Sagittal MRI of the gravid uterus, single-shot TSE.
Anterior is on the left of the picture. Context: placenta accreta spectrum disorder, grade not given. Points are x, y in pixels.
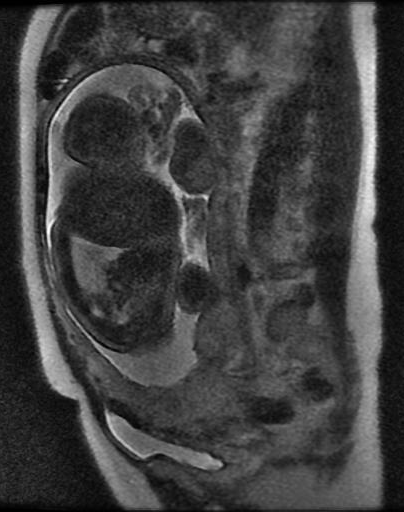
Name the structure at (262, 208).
Iliopsoas muscle.
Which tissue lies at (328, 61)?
Paraspinal muscle.
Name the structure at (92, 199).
Fetal trunk.